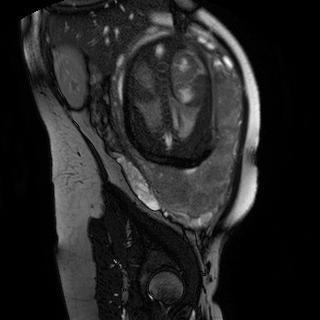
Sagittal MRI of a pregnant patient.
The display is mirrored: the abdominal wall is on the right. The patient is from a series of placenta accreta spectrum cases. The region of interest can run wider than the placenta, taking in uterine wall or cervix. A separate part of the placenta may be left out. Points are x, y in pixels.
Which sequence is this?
Balanced turbo field echo.
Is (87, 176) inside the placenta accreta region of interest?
No.
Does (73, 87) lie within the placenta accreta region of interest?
No.
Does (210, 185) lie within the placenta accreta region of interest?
Yes.